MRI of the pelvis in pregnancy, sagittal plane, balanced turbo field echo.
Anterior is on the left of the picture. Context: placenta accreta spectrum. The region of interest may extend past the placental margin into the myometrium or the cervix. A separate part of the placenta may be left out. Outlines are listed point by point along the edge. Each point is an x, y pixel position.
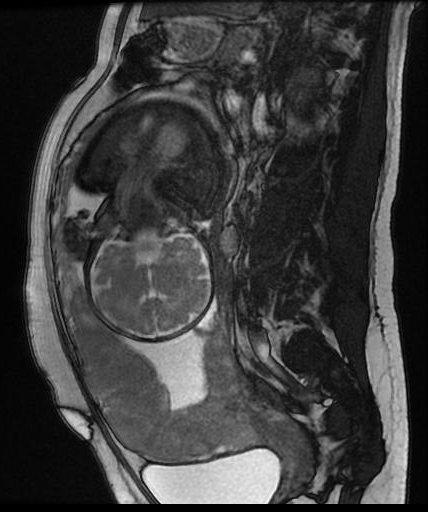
Measurements: The placental region of interest takes up about 8% of the picture's area.
Placental region of interest: outline (77, 284) (101, 327) (156, 370) (152, 378) (165, 388) (169, 410) (206, 401) (204, 345) (216, 321) (223, 323) (249, 390) (300, 424) (296, 449) (282, 458) (249, 447) (202, 463) (165, 465) (125, 448) (102, 417) (70, 337) (67, 317).